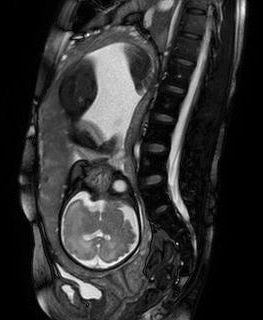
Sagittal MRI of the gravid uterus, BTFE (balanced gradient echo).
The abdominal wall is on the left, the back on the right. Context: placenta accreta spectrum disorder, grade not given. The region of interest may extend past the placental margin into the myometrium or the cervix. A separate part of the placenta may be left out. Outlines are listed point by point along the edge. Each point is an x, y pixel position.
The region of interest for placenta accreta spans about 70% of the picture's height.
{"region of interest for placenta accreta": "outline 59,74 57,95 66,114 69,142 69,166 55,217 59,243 71,262 92,272 120,269 141,249 143,264 140,272 143,284 132,296 121,299 110,291 92,282 84,282 65,271 47,237 39,205 38,112"}